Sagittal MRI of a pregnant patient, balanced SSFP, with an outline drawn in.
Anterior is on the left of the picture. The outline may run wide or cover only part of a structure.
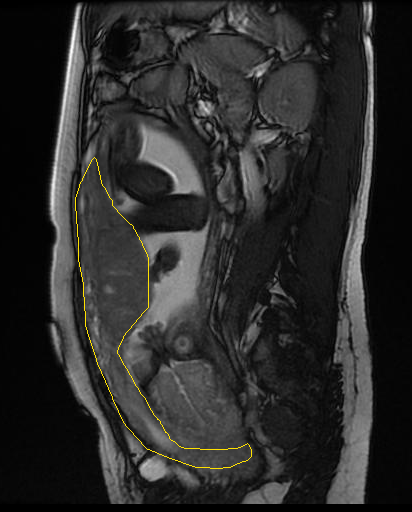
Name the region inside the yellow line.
The region of interest for placenta accreta. It spans about 60% of the picture's height. At its thickest the region measures about 20% of its long extent.